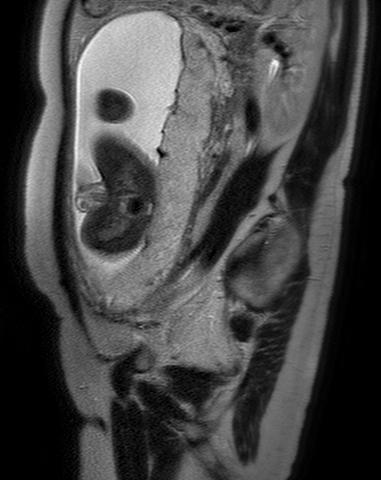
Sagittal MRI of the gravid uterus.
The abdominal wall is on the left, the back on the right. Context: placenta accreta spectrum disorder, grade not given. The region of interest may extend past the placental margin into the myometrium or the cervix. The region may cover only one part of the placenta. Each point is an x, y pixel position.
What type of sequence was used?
Single-shot fast spin echo.
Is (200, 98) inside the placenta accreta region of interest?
Yes, it is inside.
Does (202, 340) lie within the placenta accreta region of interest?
No, it lies outside the region.
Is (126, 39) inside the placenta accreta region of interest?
No, it is outside.